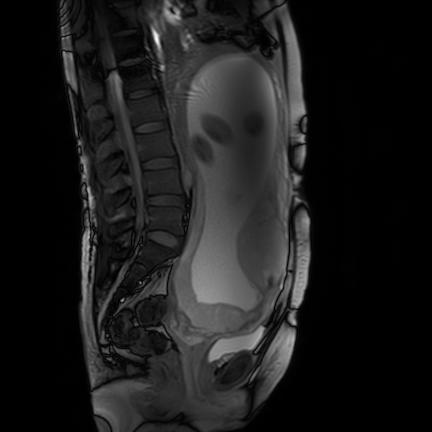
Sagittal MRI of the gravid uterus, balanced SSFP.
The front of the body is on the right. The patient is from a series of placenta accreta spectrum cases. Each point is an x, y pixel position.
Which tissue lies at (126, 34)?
Maternal vertebral body.
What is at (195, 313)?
Placenta.
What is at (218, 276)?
Amniotic fluid.